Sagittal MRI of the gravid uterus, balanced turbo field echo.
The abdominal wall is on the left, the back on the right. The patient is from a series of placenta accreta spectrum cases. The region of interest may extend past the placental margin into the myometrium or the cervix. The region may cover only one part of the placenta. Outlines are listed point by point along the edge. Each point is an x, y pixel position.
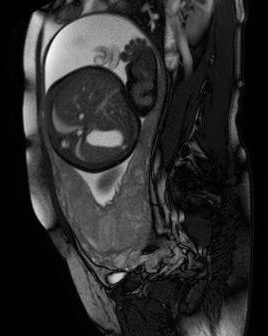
Measurements: From top to bottom the region of interest for placenta accreta covers roughly 55% of the picture. It takes up about 9% of the picture's area.
Position of the region of interest for placenta accreta: outline (162, 90) (163, 95) (160, 117) (150, 152) (148, 190) (151, 213) (151, 227) (145, 248) (131, 265) (121, 268) (108, 268) (98, 265) (86, 254) (76, 238) (56, 197) (51, 164) (47, 151) (44, 126) (46, 141) (52, 152) (79, 176) (96, 208) (109, 208) (128, 172) (128, 168) (131, 162) (136, 155) (143, 123) (155, 111).